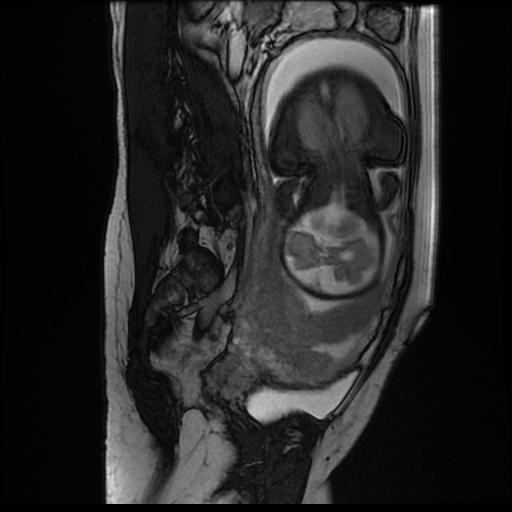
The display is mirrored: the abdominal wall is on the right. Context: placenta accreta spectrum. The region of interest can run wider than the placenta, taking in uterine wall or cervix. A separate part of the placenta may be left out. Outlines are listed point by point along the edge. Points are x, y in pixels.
Sagittal MRI of a pregnant patient, balanced steady-state free precession.
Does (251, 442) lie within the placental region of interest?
No, it lies outside the region.
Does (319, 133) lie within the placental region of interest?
No.
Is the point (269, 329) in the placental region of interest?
Yes.
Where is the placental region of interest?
Placental region of interest: outline 261,183 261,206 232,296 225,346 205,378 208,387 223,395 244,397 265,383 288,391 318,390 334,384 350,373 378,331 393,285 396,238 380,284 368,299 327,312 306,312 282,278 278,260 281,228 269,189.